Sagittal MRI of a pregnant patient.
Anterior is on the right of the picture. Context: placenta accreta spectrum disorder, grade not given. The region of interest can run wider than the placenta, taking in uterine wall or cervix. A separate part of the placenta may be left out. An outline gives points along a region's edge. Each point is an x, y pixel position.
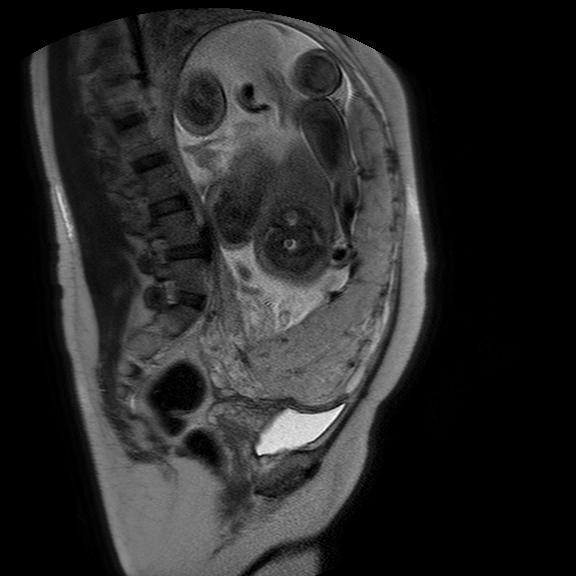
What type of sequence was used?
Single-shot turbo spin echo.
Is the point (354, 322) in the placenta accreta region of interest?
Yes, it is inside.
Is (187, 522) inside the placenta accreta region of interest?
No.
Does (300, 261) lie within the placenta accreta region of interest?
No.
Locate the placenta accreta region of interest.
Placenta accreta region of interest: outline (361, 91) (353, 101) (349, 122) (363, 175) (354, 238) (358, 270) (347, 286) (306, 319) (250, 346) (224, 258) (201, 345) (214, 391) (224, 400) (309, 410) (333, 405) (348, 396) (371, 366) (386, 333) (401, 233) (400, 186) (386, 118).